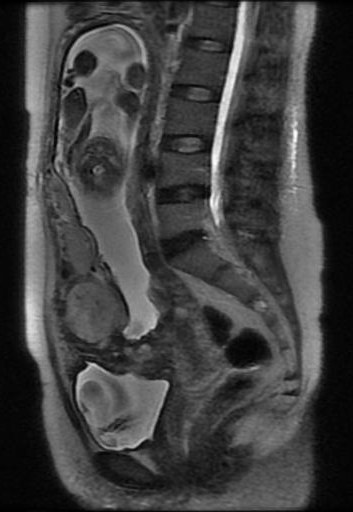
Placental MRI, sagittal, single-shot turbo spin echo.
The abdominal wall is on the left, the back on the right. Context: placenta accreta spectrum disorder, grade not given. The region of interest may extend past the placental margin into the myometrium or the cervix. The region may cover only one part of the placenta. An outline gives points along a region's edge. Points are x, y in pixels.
{"placental region of interest": "outline (52, 162) (77, 218) (94, 236) (100, 257) (123, 297) (127, 316) (119, 334) (134, 341) (158, 325) (158, 306) (148, 297) (151, 274) (126, 203) (129, 184) (137, 180) (143, 187) (159, 256) (193, 295) (217, 346) (222, 369) (212, 385) (196, 390) (182, 387) (166, 374) (137, 375) (110, 369) (96, 360) (85, 361) (62, 333) (56, 304) (57, 249) (46, 192) (46, 171)"}
The region spans about 45% of the picture's height. It fills about 10% of the picture.